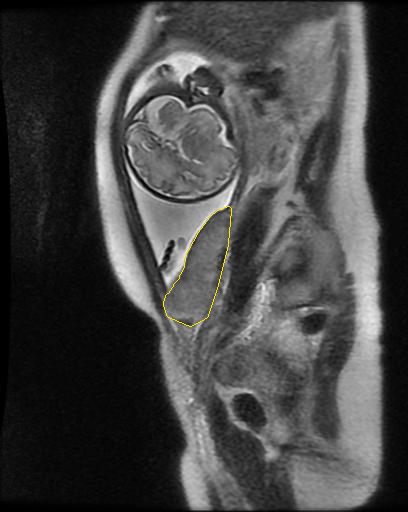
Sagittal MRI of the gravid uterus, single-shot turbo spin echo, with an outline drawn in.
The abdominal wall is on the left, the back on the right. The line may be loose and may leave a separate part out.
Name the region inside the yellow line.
The placenta accreta region of interest. At its thickest the region measures about 35% of its long extent.